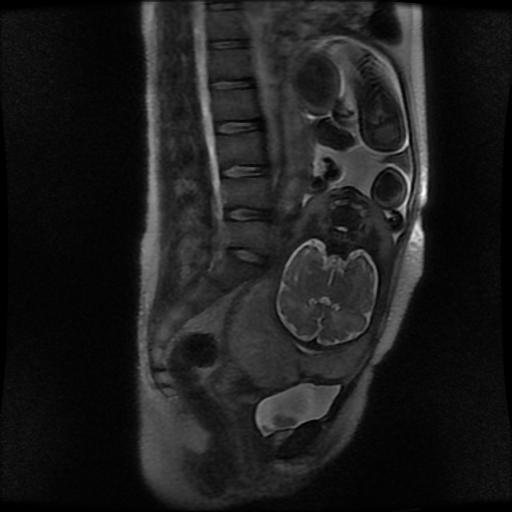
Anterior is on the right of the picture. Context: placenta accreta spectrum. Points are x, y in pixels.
MRI of the pelvis in pregnancy, sagittal plane, single-shot TSE.
Position of the maternal bowel: (374, 29).
Position of the fetal brain: (299, 312).
Position of the rectum or sigmoid colon: (198, 350).